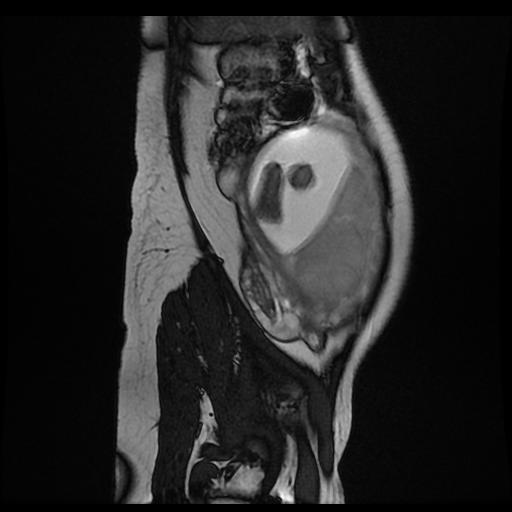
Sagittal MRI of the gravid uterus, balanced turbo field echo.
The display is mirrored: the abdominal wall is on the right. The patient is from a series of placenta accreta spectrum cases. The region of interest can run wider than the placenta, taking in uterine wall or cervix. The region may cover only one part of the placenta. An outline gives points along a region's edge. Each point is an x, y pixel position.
Region of interest for placenta accreta: outline 357,156 316,234 296,253 278,256 281,285 296,311 321,322 348,315 371,279 377,208.
From top to bottom the region covers roughly 30% of the picture.